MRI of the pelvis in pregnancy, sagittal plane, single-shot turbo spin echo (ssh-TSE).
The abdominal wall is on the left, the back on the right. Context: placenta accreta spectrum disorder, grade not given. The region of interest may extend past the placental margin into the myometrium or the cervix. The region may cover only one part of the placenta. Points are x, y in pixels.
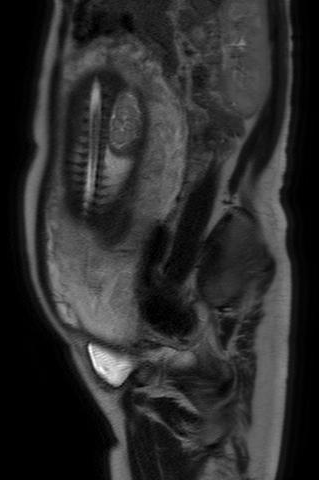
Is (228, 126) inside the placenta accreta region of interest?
No, it is outside.
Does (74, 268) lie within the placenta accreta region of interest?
Yes, it lies within the region.